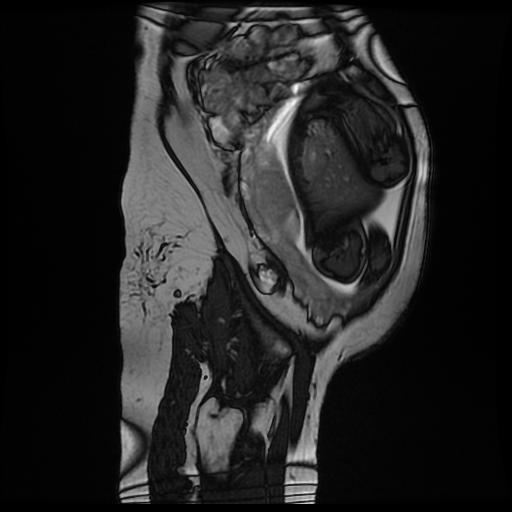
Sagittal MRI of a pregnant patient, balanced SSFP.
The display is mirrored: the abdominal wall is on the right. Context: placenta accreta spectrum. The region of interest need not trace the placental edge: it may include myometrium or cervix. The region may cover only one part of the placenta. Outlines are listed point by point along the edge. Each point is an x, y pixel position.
- The placental region of interest fills about 2% of the picture.
- It is at most about 35% as thick as it is long.
Placental region of interest: outline 255,125 243,142 245,205 267,249 286,256 298,240 300,212 271,141.